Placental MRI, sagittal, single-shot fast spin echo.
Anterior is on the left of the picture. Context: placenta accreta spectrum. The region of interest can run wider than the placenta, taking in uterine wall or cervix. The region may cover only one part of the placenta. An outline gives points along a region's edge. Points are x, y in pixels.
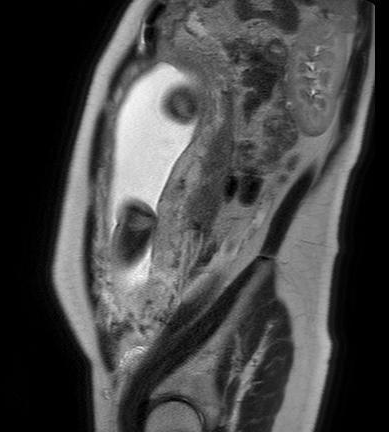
The region of interest for placenta accreta fills about 6% of the picture. It spans about 45% of the picture's height.
Region of interest for placenta accreta: outline 207,142 230,151 226,177 178,300 157,331 114,335 98,316 100,287 138,291 145,285 159,226 159,199 171,170 187,149.